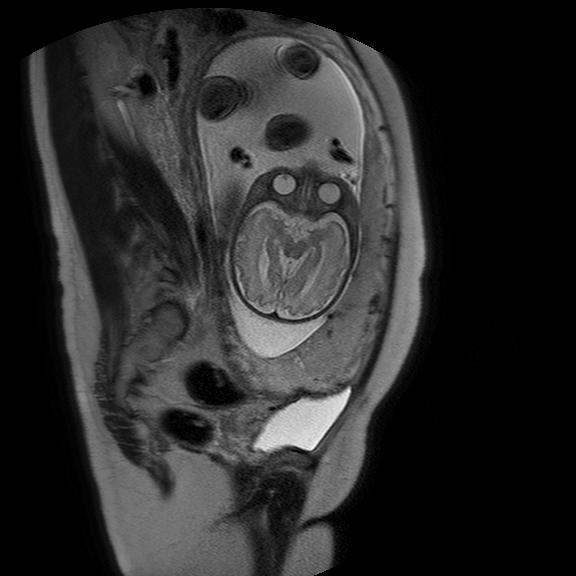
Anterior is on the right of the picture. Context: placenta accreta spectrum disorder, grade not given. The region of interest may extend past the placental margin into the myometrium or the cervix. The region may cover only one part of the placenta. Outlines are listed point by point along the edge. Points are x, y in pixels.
Sagittal MRI of a pregnant patient, single-shot turbo spin echo.
The placental region of interest takes up about 4% of the picture's area. At its thickest the region measures about 20% of its long extent.
Placental region of interest: outline 376,123 367,124 363,249 355,280 328,323 264,361 226,329 232,358 259,397 334,391 362,361 383,306 397,196 392,147.